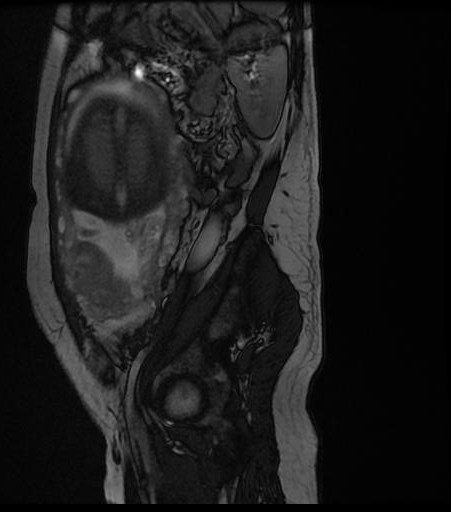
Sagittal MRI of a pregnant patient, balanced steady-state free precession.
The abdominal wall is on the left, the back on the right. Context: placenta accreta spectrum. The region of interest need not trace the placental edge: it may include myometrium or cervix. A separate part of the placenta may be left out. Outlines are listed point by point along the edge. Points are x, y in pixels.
- The placental region of interest spans about 20% of the picture's height.
- It fills about 2% of the picture.
Position of the placental region of interest: outline 79,242 95,249 138,295 156,255 157,295 149,317 107,332 94,329 67,277 66,253.